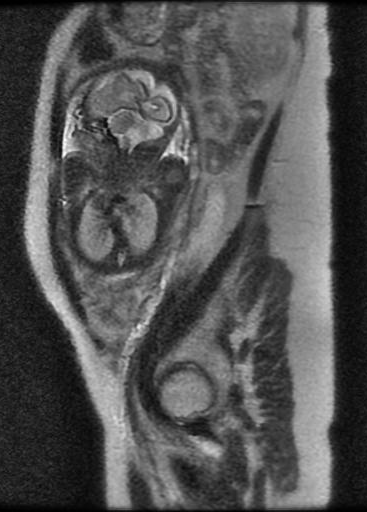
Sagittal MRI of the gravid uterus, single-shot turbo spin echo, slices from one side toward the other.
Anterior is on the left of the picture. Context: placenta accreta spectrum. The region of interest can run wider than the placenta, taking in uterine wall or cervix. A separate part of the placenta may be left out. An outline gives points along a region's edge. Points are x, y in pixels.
Image 1: region of interest for placenta accreta, outline 65,239 74,263 95,279 135,274 175,241 165,272 140,312 106,325 83,305 71,280.
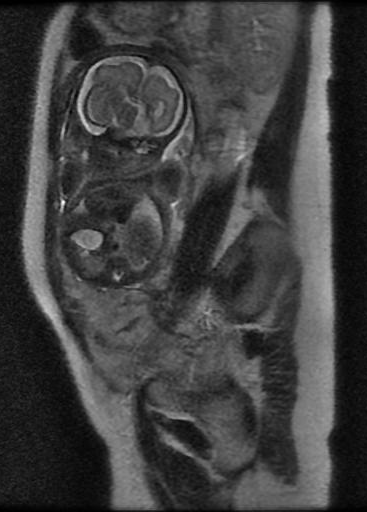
Image 2: region of interest, outline 175,205 180,229 177,250 170,285 154,332 147,341 133,348 103,344 81,321 67,299 59,276 58,249 69,268 85,284 100,289 132,289 152,274 170,241 175,227.
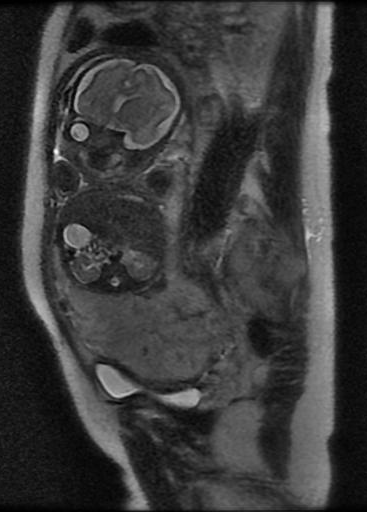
Image 3: region of interest, outline 179,158 188,163 185,269 228,314 228,328 225,347 203,379 154,388 95,354 84,340 52,288 49,243 66,278 86,289 124,296 152,288 165,275 167,206.
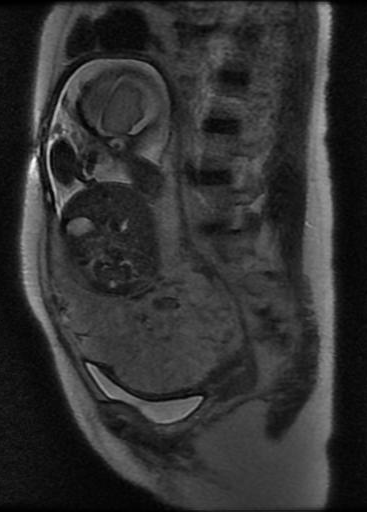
Image 4: region of interest, outline 173,129 185,227 240,312 252,357 248,381 223,393 158,397 132,391 77,348 62,327 47,278 52,219 79,290 125,301 162,284 161,159.
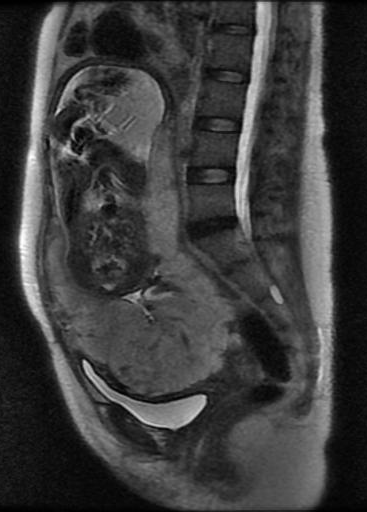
Image 5: region of interest, outline 175,109 185,244 232,303 238,365 233,384 145,398 110,383 63,328 43,271 47,207 63,232 60,261 72,286 142,308 160,271 141,196 152,140.
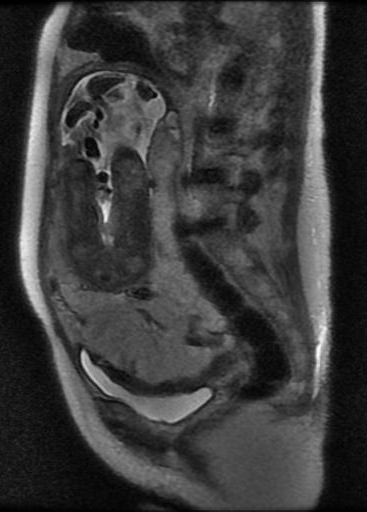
Image 6: region of interest, outline 172,115 181,157 170,194 176,240 195,291 243,348 239,372 181,396 132,392 107,377 63,319 44,277 42,253 56,150 56,220 68,271 106,298 145,285 153,273 149,145 158,124.
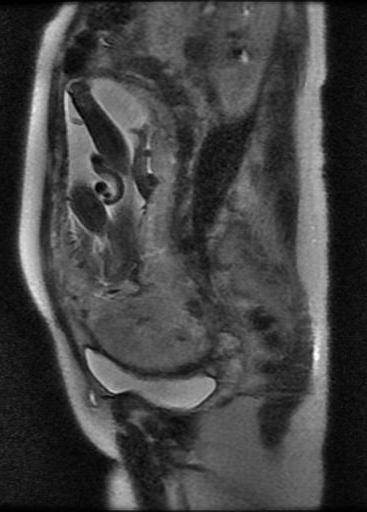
Image 7: region of interest, outline 166,112 179,130 173,184 175,234 183,259 208,301 214,345 205,366 195,374 146,377 133,374 99,352 73,318 50,278 48,228 56,149 64,120 65,207 72,245 80,263 106,291 138,289 142,210 158,175 150,151 156,126.
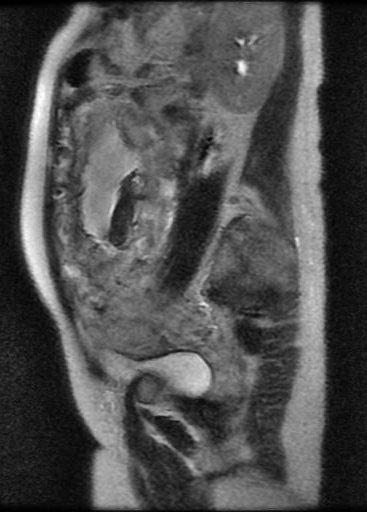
Image 8: region of interest, outline 123,103 138,103 159,124 178,152 181,178 148,328 133,349 102,345 81,324 55,230 60,142 73,115 78,197 90,233 112,252 127,246 138,227 143,169 115,121.